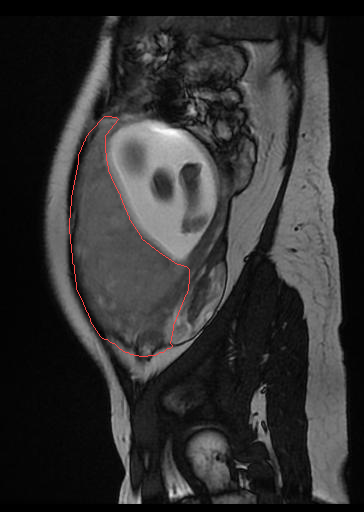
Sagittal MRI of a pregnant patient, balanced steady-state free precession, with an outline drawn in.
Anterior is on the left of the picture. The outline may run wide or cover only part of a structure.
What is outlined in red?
The placental region of interest. It fills about 8% of the picture.